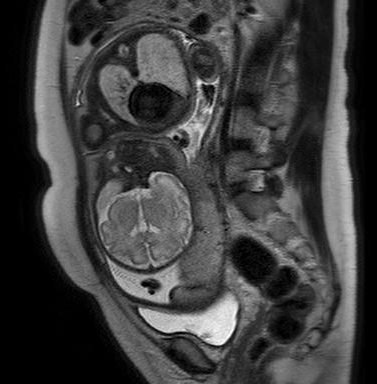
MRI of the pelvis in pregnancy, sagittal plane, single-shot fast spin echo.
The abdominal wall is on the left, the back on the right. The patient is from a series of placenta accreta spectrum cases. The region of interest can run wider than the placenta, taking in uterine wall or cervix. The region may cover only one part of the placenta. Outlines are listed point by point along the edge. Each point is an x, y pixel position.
The region of interest for placenta accreta is at most about 25% as thick as it is long. It takes up about 3% of the picture's area.
Position of the region of interest for placenta accreta: outline 203,150 208,153 224,215 222,287 211,306 181,310 169,303 173,290 186,287 179,276 179,266 197,239 192,168.